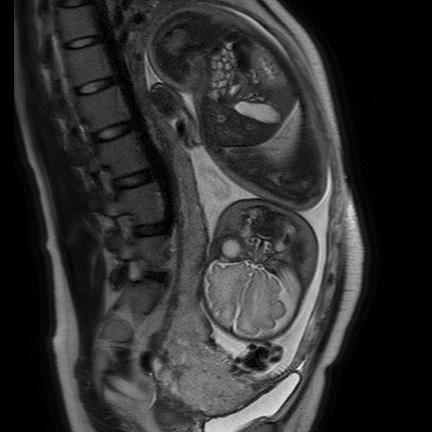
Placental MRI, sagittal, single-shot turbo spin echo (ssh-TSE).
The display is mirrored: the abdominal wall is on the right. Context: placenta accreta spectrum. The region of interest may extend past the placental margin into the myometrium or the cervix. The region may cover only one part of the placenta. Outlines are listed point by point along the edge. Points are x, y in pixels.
- The placenta accreta region of interest fills about 6% of the picture.
Position of the placenta accreta region of interest: outline 159,117 158,128 179,175 180,247 170,316 152,362 159,394 156,419 199,422 246,406 294,369 274,382 256,384 235,373 210,342 209,324 196,302 208,237 186,153.